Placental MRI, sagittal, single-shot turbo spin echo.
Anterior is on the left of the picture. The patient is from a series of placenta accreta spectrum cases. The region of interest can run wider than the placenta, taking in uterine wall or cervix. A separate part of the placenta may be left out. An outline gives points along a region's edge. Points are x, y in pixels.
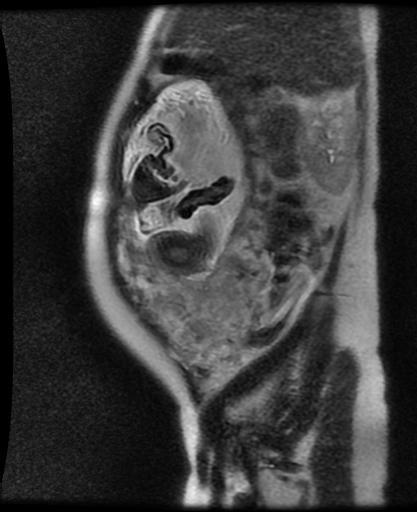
Position of the region of interest for placenta accreta: outline 258,184 267,256 262,301 226,359 195,359 139,316 124,287 120,253 129,234 167,273 194,286 223,257.
The region spans about 35% of the picture's height.